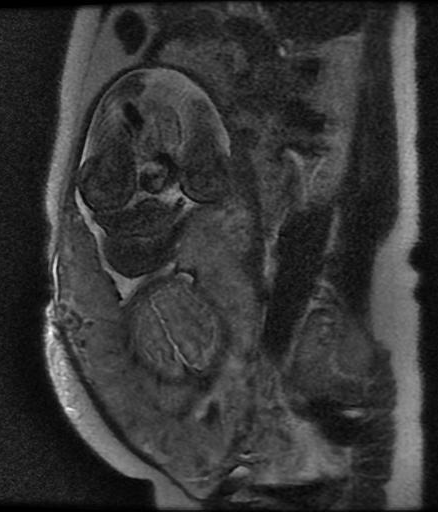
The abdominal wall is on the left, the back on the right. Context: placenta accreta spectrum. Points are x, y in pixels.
Sagittal MRI of the gravid uterus, single-shot turbo spin echo (ssh-TSE).
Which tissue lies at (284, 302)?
Iliopsoas muscle.
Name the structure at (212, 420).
Placenta.
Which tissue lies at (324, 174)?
Maternal bowel.
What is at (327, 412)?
Hip bone.
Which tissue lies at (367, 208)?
Paraspinal muscle.